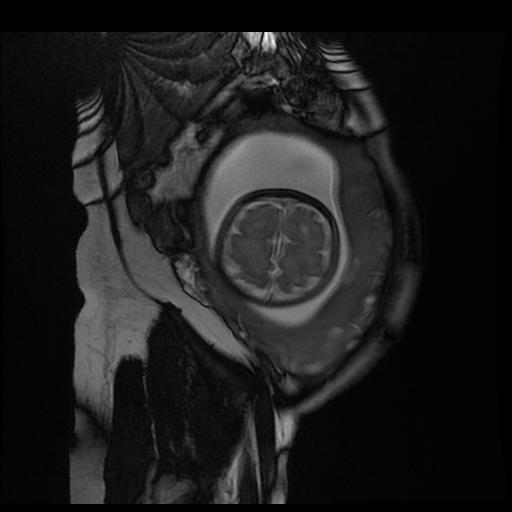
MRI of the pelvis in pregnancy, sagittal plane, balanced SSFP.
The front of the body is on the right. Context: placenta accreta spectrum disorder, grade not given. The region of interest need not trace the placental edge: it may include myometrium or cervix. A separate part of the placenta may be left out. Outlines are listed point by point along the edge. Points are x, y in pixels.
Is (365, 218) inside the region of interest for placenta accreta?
Yes.
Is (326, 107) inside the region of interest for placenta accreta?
No.
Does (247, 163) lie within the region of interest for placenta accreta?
No, it is outside.
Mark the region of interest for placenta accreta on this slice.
Region of interest for placenta accreta: outline 364,152 336,157 350,265 326,306 303,320 279,323 238,305 244,334 298,375 342,356 371,314 384,273 389,220.